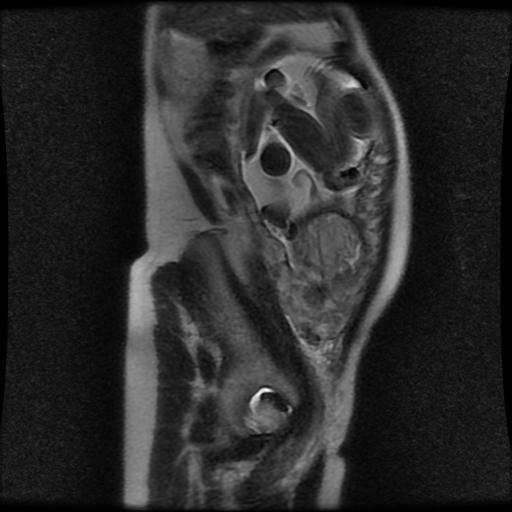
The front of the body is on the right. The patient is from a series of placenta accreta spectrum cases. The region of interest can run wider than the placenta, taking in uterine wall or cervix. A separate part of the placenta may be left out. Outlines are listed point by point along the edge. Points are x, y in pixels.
Sagittal MRI of the gravid uterus.
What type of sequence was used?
Single-shot TSE.
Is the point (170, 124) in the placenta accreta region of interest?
No.
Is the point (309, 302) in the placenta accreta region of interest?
Yes, it lies within the region.
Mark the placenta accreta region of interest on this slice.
Placenta accreta region of interest: outline (369, 185) (362, 206) (362, 260) (330, 286) (308, 285) (292, 273) (265, 227) (271, 266) (299, 336) (339, 346) (345, 324) (375, 263) (381, 202).